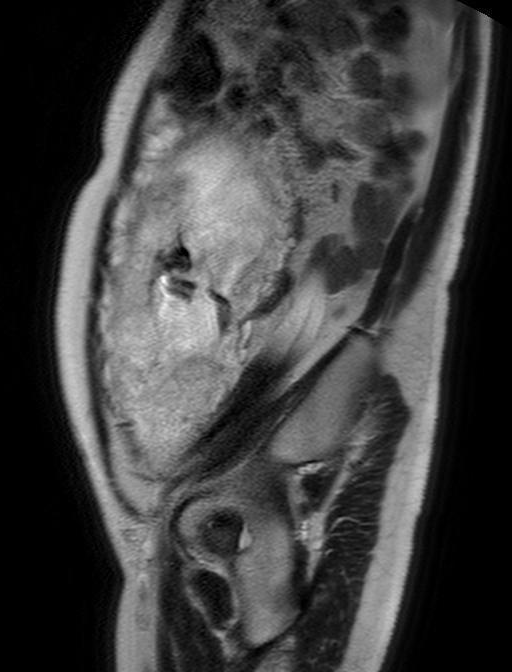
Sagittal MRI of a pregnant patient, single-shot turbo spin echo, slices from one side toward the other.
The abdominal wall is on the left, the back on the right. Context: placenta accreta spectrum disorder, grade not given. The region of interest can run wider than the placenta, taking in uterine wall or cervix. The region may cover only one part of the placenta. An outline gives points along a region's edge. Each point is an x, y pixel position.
Image 1: placental region of interest, outline 158,175 174,189 174,208 152,288 156,335 196,359 217,344 243,277 279,241 237,361 182,454 165,467 131,455 107,411 97,365 114,224.
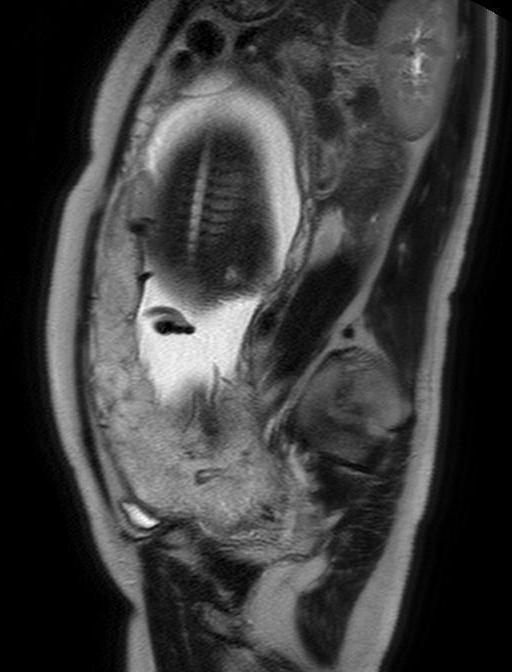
Image 2: region of interest, outline 126,181 134,185 128,348 152,406 175,443 212,453 219,442 219,402 248,355 259,425 288,463 298,492 299,515 278,538 229,531 203,519 154,515 125,489 108,458 88,370 91,298 103,208.
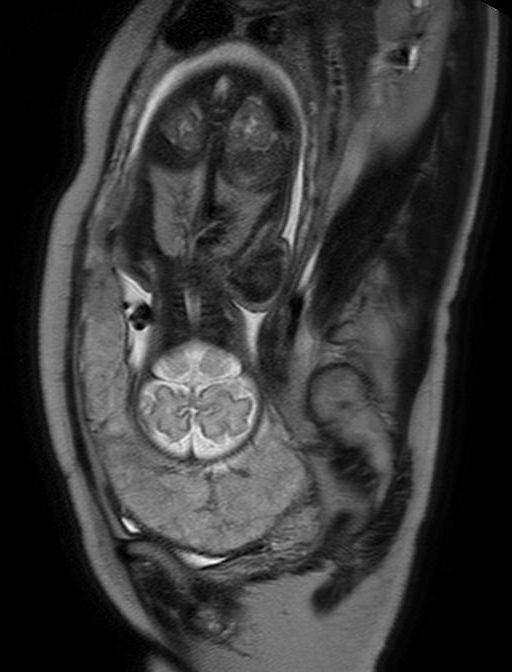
Image 3: region of interest, outline 108,246 121,273 131,427 148,454 185,475 227,474 261,445 273,408 316,478 307,540 231,554 176,549 126,512 93,444 78,378 84,290.
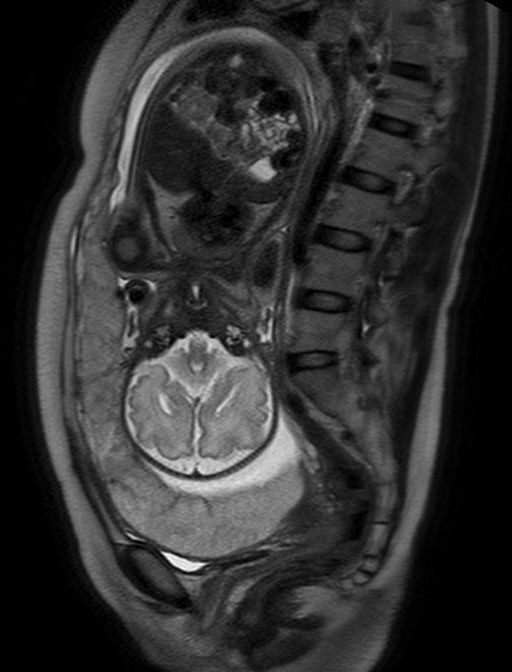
Image 4: region of interest, outline 107,181 106,262 119,313 118,409 132,459 181,499 243,499 271,487 305,448 338,528 308,545 256,545 191,560 161,551 120,521 92,466 70,365 76,238.
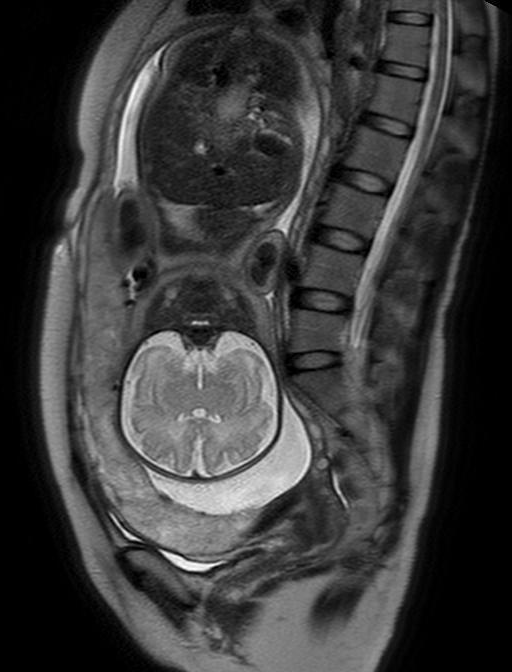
Image 5: region of interest, outline 102,182 109,251 124,295 115,407 121,442 147,478 175,503 198,513 275,503 307,481 318,464 328,468 339,519 335,530 312,547 292,536 273,536 221,556 188,558 137,536 102,502 77,420 71,360 77,238 88,202.
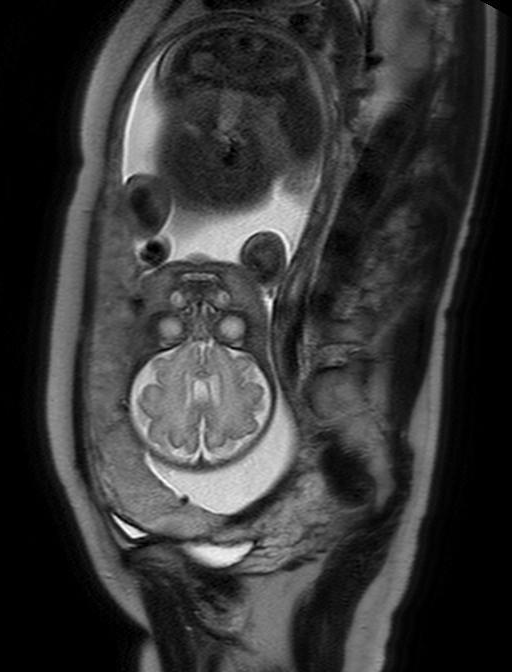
Image 6: region of interest, outline 118,136 124,235 136,285 131,369 123,400 124,435 152,480 195,509 221,516 247,513 262,505 295,460 299,456 304,459 285,508 235,545 194,545 148,533 116,511 86,449 89,294 99,217.
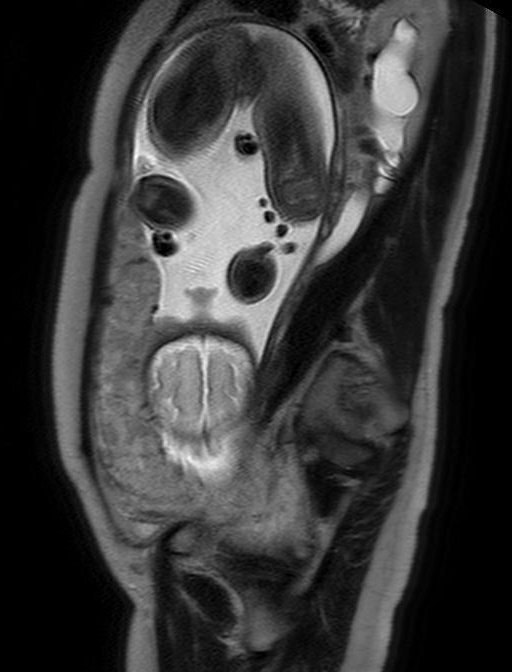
Image 7: region of interest, outline 125,188 132,221 161,282 145,351 151,436 172,465 214,484 235,508 228,520 157,523 130,516 105,480 93,432 90,366 113,219.
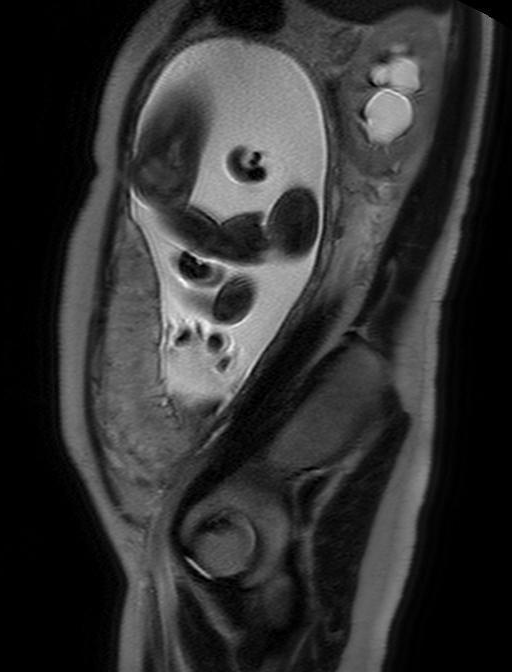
Image 8: region of interest, outline 124,205 151,271 164,396 181,418 207,417 172,473 154,483 123,468 93,406 105,277.
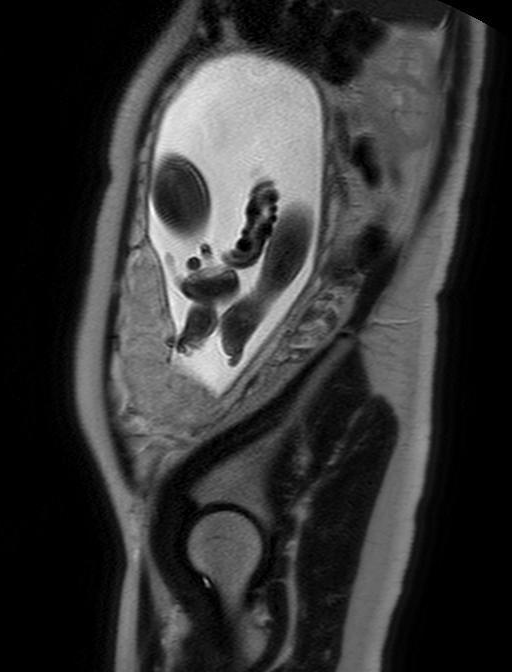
Image 9: region of interest, outline 142,240 152,253 171,366 236,395 204,428 178,437 124,425 110,386 115,299.
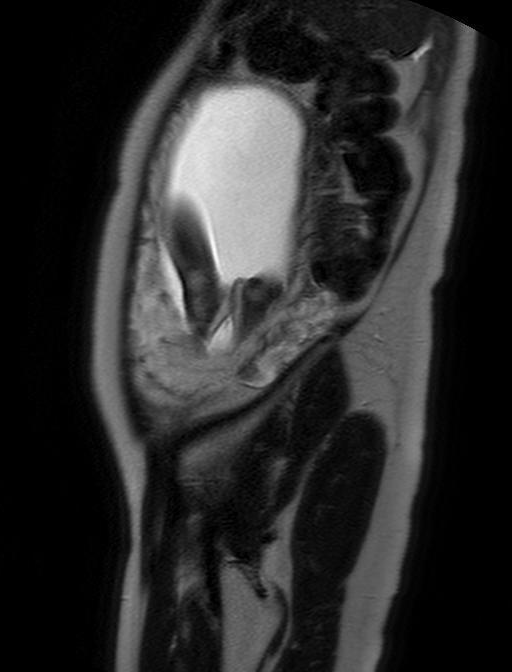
Image 10: region of interest, outline 144,205 153,263 177,321 197,346 239,365 207,389 174,396 140,378 131,358 131,290.